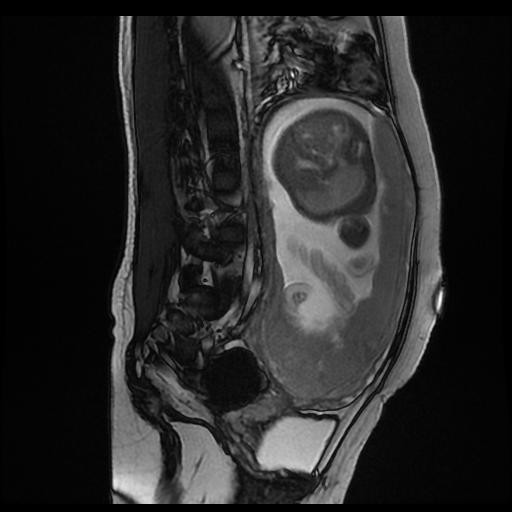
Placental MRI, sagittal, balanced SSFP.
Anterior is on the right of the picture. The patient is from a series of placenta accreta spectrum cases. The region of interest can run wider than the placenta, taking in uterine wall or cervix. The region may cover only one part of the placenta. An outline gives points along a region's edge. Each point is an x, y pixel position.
The placental region of interest takes up about 7% of the picture's area.
{"placental region of interest": "outline 379,117 376,141 386,182 380,242 383,261 375,272 370,299 358,304 347,327 343,347 332,348 290,326 279,267 266,224 260,220 262,293 252,308 245,338 262,371 298,408 322,411 352,402 375,379 396,330 407,286 416,188 398,142"}